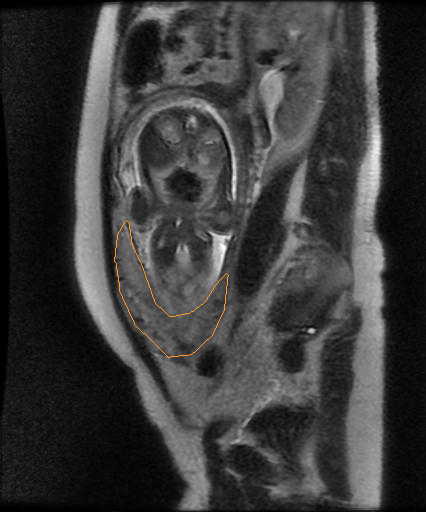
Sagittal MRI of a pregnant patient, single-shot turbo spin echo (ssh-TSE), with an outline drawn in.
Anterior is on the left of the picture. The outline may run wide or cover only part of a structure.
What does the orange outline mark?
The placental region of interest. From top to bottom the region covers roughly 25% of the picture.